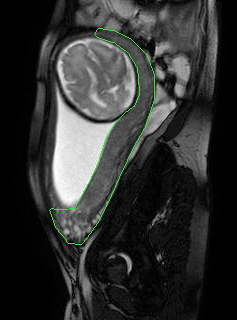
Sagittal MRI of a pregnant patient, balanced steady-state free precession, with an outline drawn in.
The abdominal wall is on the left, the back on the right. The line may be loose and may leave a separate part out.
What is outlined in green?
The region of interest for placenta accreta. It is at most about 15% as thick as it is long. It fills about 7% of the picture.